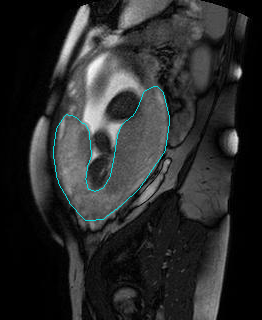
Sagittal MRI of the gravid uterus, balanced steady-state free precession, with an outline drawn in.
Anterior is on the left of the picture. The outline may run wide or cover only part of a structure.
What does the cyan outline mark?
The region of interest for placenta accreta. It fills about 8% of the picture.